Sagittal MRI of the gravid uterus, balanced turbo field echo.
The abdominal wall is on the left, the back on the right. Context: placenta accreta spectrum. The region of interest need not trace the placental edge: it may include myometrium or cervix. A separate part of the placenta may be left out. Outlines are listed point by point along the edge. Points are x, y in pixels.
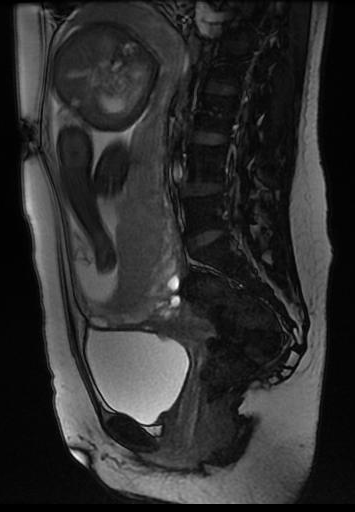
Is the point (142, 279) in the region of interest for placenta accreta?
Yes.
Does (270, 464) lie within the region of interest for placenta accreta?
No, it lies outside the region.
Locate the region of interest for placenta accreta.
Region of interest for placenta accreta: outline 174,92 167,123 167,163 170,201 186,266 180,278 180,298 210,322 213,333 198,352 169,334 100,328 87,321 119,285 118,234 121,205 128,202 132,136 165,95.